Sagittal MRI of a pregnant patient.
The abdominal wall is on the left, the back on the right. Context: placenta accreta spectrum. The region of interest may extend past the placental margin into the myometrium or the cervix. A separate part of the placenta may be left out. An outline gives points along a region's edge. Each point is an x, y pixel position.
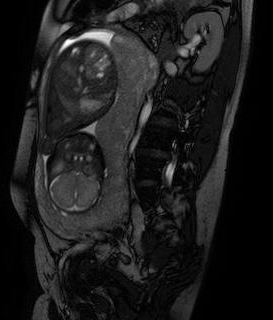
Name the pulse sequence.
Balanced turbo field echo.
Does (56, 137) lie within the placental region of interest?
No, it lies outside the region.
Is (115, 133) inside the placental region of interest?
Yes, it is inside.
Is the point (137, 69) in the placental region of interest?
Yes, it lies within the region.
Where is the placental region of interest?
Placental region of interest: outline (121, 26) (136, 33) (143, 40) (154, 54) (158, 67) (157, 83) (146, 96) (139, 113) (137, 128) (128, 145) (128, 217) (122, 225) (103, 236) (71, 240) (57, 235) (47, 224) (54, 217) (86, 215) (97, 206) (102, 197) (107, 165) (104, 149) (97, 138) (97, 125) (115, 107) (119, 94) (120, 78) (112, 39).